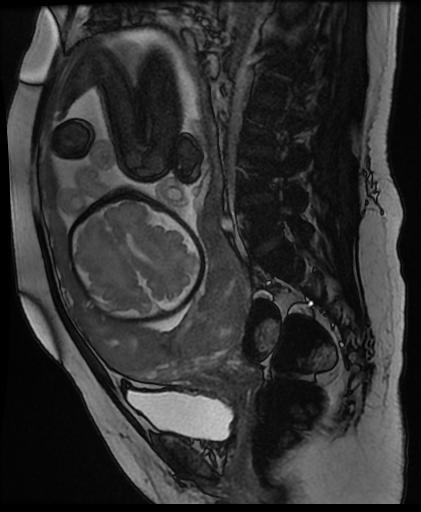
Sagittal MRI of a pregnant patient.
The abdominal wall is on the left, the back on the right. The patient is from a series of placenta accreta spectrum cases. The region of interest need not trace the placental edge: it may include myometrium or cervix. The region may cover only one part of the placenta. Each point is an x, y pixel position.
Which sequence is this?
Balanced steady-state free precession.
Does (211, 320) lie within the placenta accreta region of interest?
Yes, it lies within the region.
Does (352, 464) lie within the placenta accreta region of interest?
No, it lies outside the region.
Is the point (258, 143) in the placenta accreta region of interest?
No, it is outside.